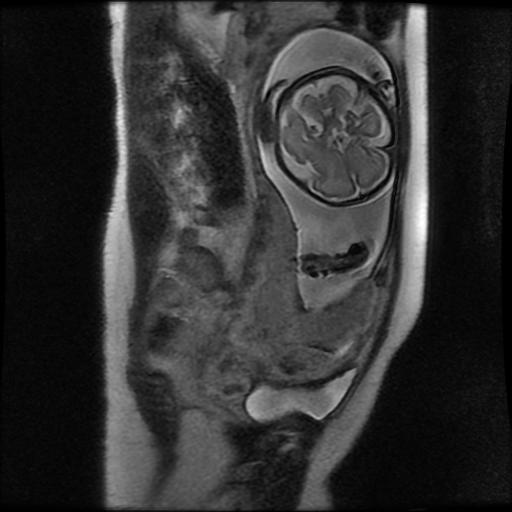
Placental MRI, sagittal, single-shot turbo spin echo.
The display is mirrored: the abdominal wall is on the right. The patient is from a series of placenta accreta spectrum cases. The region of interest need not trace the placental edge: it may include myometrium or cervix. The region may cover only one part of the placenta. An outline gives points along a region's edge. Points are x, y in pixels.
{"region of interest for placenta accreta": "outline 264,178 256,179 258,221 242,286 200,370 201,391 218,398 237,399 260,383 320,386 362,363 390,288 386,258 341,304 303,309 295,278 295,222"}
The region fills about 7% of the picture.